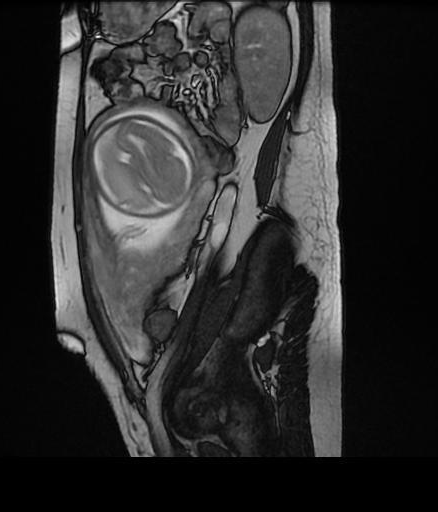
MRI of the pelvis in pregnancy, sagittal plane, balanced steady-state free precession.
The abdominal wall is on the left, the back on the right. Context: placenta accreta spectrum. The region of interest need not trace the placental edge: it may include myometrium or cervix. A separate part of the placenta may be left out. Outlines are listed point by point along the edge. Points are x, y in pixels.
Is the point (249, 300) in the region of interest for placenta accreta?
No.
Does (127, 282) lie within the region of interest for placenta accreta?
Yes, it lies within the region.
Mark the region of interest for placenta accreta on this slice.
Region of interest for placenta accreta: outline (208, 178) (208, 197) (201, 225) (187, 259) (167, 278) (143, 311) (139, 329) (147, 344) (143, 364) (123, 345) (101, 300) (86, 226) (85, 181) (98, 217) (117, 253) (132, 248) (149, 254) (176, 228) (186, 206).